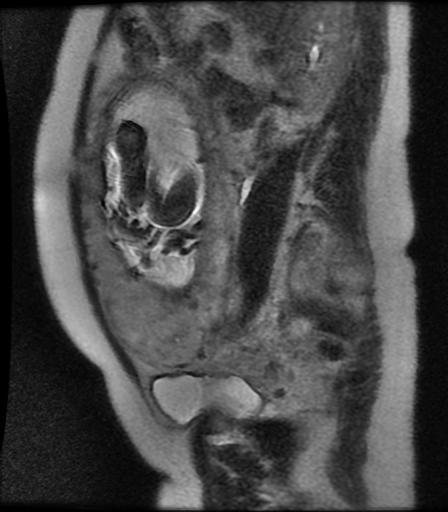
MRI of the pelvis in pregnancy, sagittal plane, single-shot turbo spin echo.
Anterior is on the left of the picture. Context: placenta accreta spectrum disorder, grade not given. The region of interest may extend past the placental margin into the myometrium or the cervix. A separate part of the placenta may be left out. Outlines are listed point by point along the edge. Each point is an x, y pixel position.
The placenta accreta region of interest fills about 8% of the picture. From top to bottom the region covers roughly 50% of the picture.
Placenta accreta region of interest: outline 100,114 105,234 132,279 152,288 171,290 192,274 209,172 207,124 238,149 229,316 220,350 204,363 174,370 147,361 111,327 90,278 80,172.